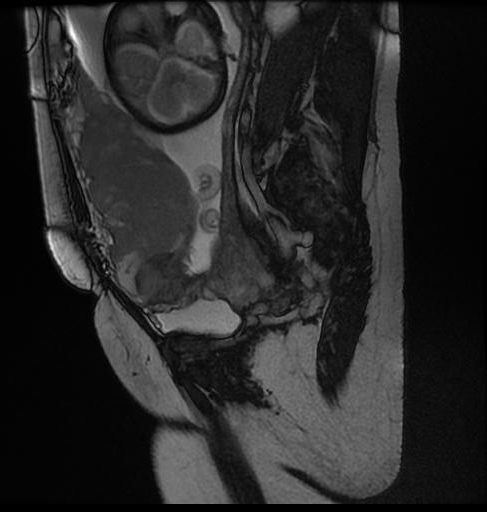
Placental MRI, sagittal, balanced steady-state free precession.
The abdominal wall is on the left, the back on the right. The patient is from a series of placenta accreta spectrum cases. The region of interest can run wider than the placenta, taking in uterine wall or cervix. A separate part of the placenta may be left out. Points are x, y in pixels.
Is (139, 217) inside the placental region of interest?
Yes, it is inside.
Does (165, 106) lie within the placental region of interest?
No, it is outside.
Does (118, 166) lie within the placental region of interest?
Yes.